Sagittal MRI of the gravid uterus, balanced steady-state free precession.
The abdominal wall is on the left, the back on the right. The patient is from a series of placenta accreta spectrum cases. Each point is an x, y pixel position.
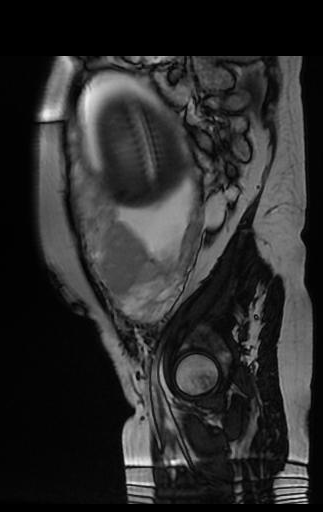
Position of the maternal bowel: (212, 79) and (228, 163).
Position of the fetal trunk: (117, 123) and (133, 178).
Position of the amniotic fluid: (158, 227).
Position of the placenta: (119, 283).
Position of the iliopsoas muscle: (231, 286).
Position of the gluteal muscle: (270, 439).